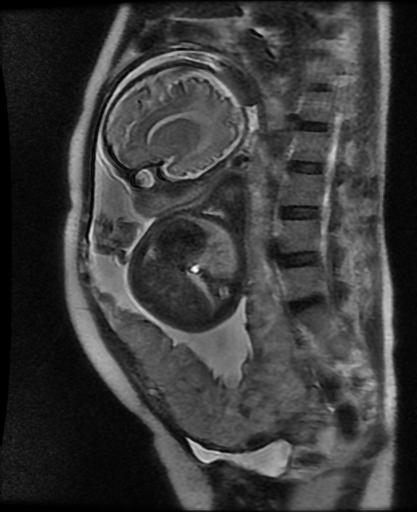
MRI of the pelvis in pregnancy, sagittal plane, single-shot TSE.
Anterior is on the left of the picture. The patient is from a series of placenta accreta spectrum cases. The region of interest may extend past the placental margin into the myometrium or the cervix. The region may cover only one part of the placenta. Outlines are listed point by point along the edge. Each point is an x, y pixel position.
Placenta accreta region of interest: outline (265, 135) (277, 188) (269, 258) (322, 410) (312, 435) (293, 446) (280, 436) (250, 450) (217, 451) (180, 433) (123, 355) (101, 298) (117, 311) (157, 326) (174, 350) (189, 347) (218, 382) (238, 388) (255, 352) (250, 327) (247, 196) (253, 158).
From top to bottom the region covers roughly 60% of the picture. It fills about 10% of the picture.